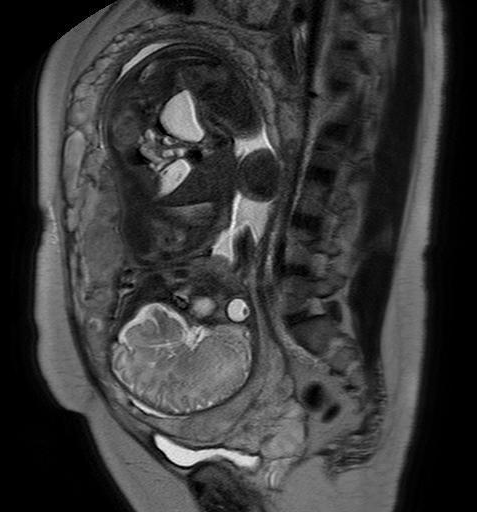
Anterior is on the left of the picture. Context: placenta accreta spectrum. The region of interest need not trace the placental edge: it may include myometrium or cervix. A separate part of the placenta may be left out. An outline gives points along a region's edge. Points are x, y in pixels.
Placental MRI, sagittal, single-shot turbo spin echo (ssh-TSE).
Position of the region of interest for placenta accreta: outline 103,150 115,182 119,209 114,224 120,246 106,333 107,372 143,413 166,420 207,413 244,388 258,359 259,343 251,270 265,253 257,283 288,369 288,386 218,444 199,447 157,431 119,402 90,358 74,309 72,245 90,172.
- The region spans about 60% of the picture's height.